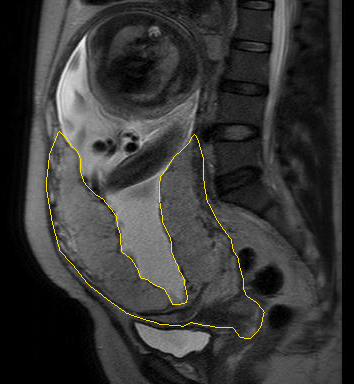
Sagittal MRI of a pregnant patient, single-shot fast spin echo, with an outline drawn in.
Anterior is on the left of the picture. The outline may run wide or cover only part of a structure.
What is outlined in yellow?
The region of interest for placenta accreta. From top to bottom the region covers roughly 55% of the picture.